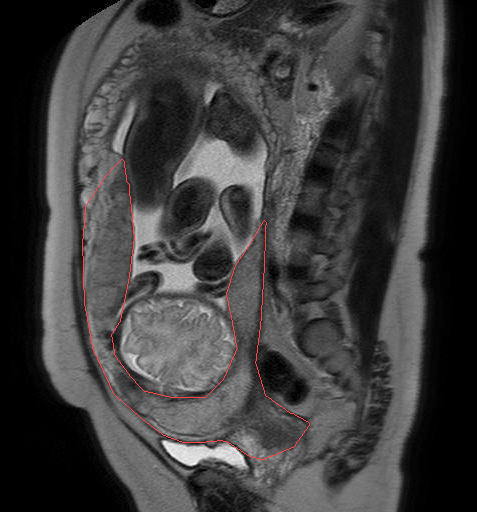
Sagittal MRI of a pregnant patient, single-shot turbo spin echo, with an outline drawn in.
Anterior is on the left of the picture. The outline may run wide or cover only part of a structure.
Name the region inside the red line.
The placental region of interest. It spans about 60% of the picture's height. It takes up about 8% of the picture's area.